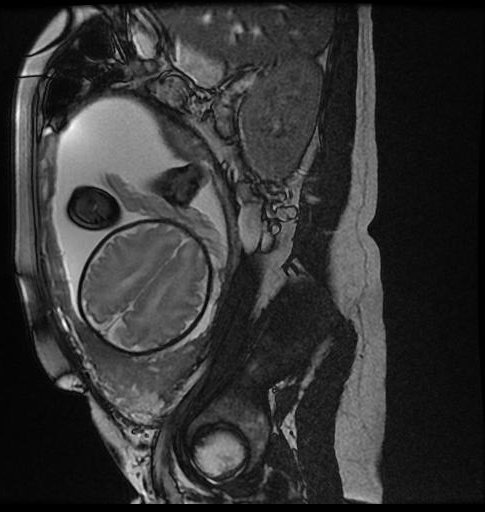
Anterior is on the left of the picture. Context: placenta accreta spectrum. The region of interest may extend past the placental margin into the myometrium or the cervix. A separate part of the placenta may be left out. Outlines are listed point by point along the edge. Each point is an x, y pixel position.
Sagittal MRI of a pregnant patient.
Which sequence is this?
BTFE (balanced gradient echo).
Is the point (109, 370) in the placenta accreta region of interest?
Yes.
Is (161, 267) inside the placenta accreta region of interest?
No, it is outside.
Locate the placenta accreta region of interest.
Placenta accreta region of interest: outline 50,212 72,308 86,330 115,351 141,361 171,357 208,333 202,361 174,396 166,417 152,426 128,421 112,407 70,341 41,262 43,222.